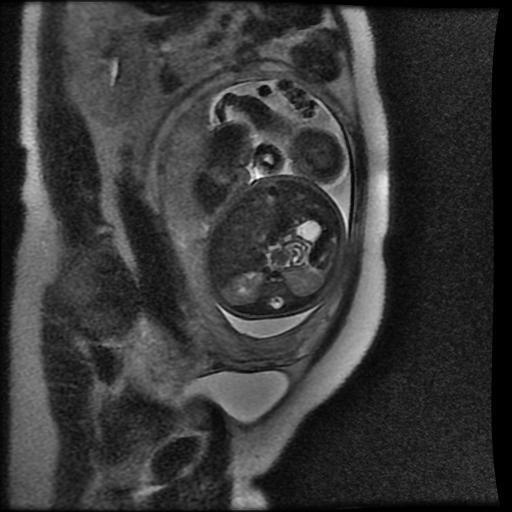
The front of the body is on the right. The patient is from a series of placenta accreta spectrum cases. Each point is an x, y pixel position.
Sagittal MRI of the gravid uterus, single-shot turbo spin echo (ssh-TSE).
Maternal bowel: (191, 61).
Maternal kidney: (115, 112).
Paraspinal muscle: (69, 144).
Placenta: (177, 185).
Iliopsoas muscle: (157, 293).
Myometrium: (284, 351).
Maternal bladder: (250, 394).
Gluteal muscle: (70, 401).
Subcutaneous fat: (40, 444).